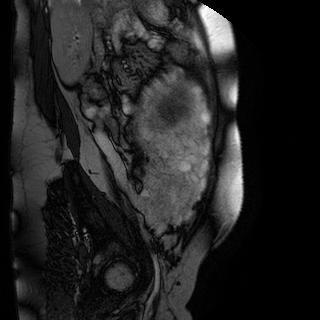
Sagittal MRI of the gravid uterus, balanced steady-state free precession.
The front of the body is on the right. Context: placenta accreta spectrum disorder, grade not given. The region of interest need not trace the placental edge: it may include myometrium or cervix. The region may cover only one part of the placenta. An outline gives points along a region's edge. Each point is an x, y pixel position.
The region of interest for placenta accreta spans about 25% of the picture's height.
Position of the region of interest for placenta accreta: outline (147, 145) (149, 158) (143, 178) (142, 207) (148, 222) (160, 232) (167, 222) (176, 225) (190, 219) (196, 197) (202, 189) (202, 182) (168, 169) (151, 154).